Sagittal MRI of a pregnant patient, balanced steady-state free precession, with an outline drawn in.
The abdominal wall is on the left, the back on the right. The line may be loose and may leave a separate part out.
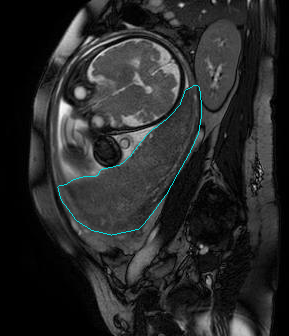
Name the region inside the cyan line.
The placental region of interest. It spans about 45% of the picture's height. It is at most about 35% as thick as it is long.